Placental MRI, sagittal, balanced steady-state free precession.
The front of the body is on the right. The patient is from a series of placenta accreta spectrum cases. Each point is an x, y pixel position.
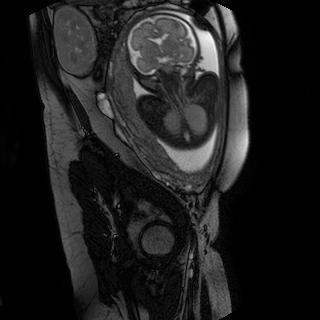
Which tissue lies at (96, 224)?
Gluteal muscle.
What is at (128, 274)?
Hip or thigh muscle.
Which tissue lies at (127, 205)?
Hip bone.
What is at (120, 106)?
Placenta.
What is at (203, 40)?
Amniotic fluid.